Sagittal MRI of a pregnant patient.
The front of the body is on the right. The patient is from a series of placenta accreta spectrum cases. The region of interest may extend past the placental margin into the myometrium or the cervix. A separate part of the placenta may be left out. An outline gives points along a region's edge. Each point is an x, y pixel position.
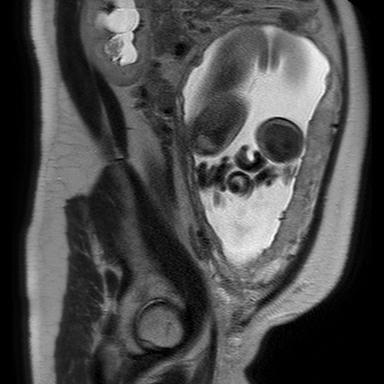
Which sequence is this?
Single-shot TSE.
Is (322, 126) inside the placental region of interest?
Yes, it lies within the region.
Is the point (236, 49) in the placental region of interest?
No, it lies outside the region.
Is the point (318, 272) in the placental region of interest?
No, it is outside.
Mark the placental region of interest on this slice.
Placental region of interest: outline 335,70 311,121 295,194 284,222 266,255 250,264 245,273 248,277 268,283 286,270 307,230 342,107 343,82.